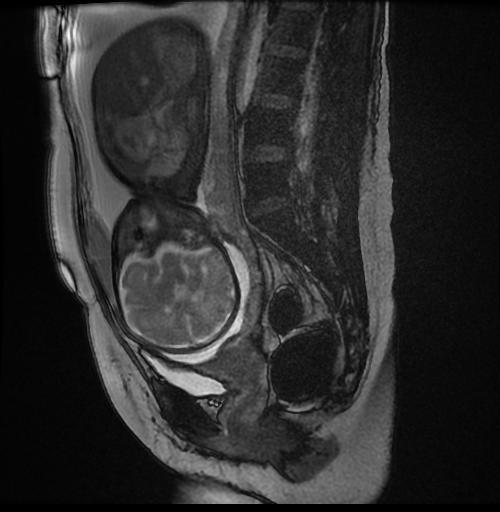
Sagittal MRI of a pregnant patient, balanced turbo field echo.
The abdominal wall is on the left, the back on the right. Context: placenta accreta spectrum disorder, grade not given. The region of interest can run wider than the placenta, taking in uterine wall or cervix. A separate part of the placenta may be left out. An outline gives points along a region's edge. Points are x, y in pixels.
- At its thickest the region of interest for placenta accreta measures about 10% of its long extent.
- It fills about 3% of the picture.
Region of interest for placenta accreta: outline 237,5 240,23 227,106 240,213 259,255 259,316 254,335 262,349 267,383 248,387 231,384 192,365 213,361 229,337 241,334 254,278 249,257 217,226 206,199 204,180 209,156 213,67 220,36.